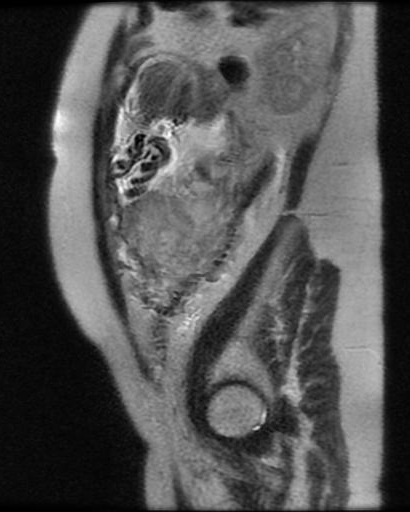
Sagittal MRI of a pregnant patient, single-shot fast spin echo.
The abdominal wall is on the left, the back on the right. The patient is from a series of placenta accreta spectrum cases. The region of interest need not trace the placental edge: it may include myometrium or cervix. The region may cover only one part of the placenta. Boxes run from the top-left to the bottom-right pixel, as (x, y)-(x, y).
At its thickest the placental region of interest measures about 55% of its long extent. It spans about 30% of the picture's height.
{"placental region of interest": "box (109, 150)-(238, 311)"}